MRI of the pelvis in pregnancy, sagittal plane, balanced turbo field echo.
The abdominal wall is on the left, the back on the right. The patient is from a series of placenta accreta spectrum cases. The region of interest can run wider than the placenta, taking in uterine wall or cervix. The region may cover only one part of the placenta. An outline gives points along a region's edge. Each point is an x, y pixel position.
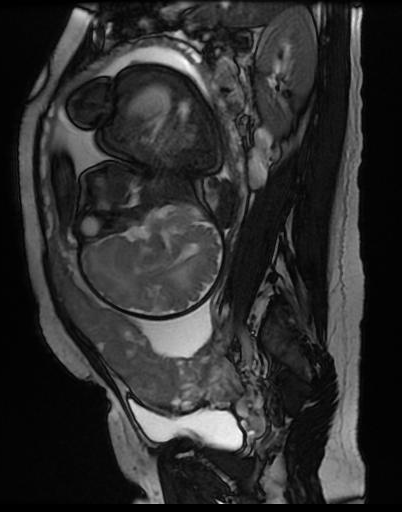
From top to bottom the region of interest for placenta accreta covers roughly 35% of the picture. It takes up about 5% of the picture's area.
{"region of interest for placenta accreta": "outline 52,240 86,299 125,317 159,355 192,358 217,334 242,392 236,404 215,408 207,401 171,418 143,405 63,308 50,273"}